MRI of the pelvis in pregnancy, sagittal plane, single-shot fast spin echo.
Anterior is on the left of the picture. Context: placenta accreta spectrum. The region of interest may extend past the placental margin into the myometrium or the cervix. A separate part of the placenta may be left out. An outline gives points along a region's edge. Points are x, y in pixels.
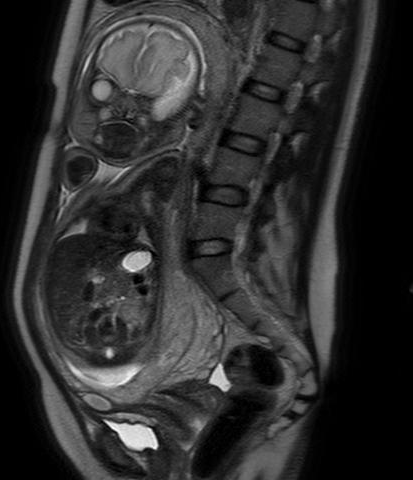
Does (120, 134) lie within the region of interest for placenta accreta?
No, it lies outside the region.
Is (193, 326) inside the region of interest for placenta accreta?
Yes, it is inside.
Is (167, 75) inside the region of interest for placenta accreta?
No, it is outside.
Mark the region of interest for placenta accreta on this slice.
Region of interest for placenta accreta: outline (147, 2) (191, 4) (211, 13) (228, 35) (233, 73) (211, 140) (192, 171) (190, 184) (184, 267) (215, 303) (225, 323) (220, 357) (199, 381) (217, 389) (217, 404) (185, 451) (154, 418) (95, 411) (80, 394) (129, 384) (156, 353) (163, 324) (168, 221) (189, 139) (205, 114) (209, 76) (206, 45) (186, 22) (157, 14) (133, 14) (91, 30) (101, 17).